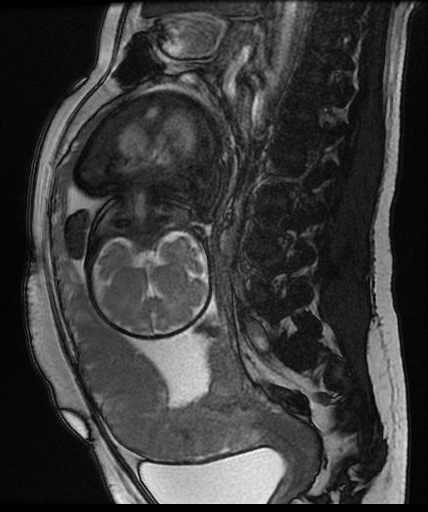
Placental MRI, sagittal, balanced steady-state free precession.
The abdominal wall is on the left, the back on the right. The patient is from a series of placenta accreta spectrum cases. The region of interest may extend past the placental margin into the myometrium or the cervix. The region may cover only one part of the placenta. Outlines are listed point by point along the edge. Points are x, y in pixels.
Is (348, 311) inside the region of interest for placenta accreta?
No.
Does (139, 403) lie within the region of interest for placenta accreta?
Yes, it is inside.
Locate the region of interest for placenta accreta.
Region of interest for placenta accreta: outline (62, 267) (81, 284) (95, 317) (150, 360) (166, 385) (167, 409) (190, 406) (207, 394) (214, 377) (212, 345) (222, 343) (255, 386) (320, 435) (289, 458) (258, 445) (197, 463) (150, 460) (122, 445) (76, 371) (58, 286).